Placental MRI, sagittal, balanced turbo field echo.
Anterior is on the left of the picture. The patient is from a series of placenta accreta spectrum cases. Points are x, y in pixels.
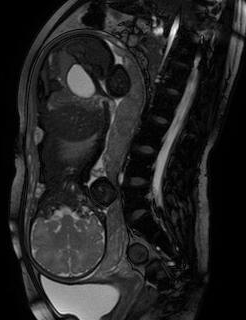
{"fetal trunk": "(80, 83)", "fetal limb": "(53, 178)", "fetal brain": "(75, 248)", "maternal bladder": "(61, 296) and (94, 298)"}